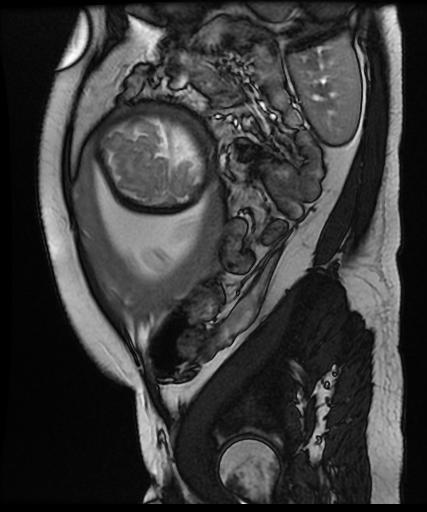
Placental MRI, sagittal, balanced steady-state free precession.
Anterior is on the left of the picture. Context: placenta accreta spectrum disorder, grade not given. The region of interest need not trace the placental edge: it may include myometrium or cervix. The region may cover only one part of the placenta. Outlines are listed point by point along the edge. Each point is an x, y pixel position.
Placenta accreta region of interest: outline 90,139 92,196 109,245 125,269 144,280 164,278 192,254 204,231 217,181 221,187 224,219 215,267 189,292 142,324 119,318 104,297 81,248 72,208 72,187 82,153.
- The region takes up about 4% of the picture's area.
- It spans about 35% of the picture's height.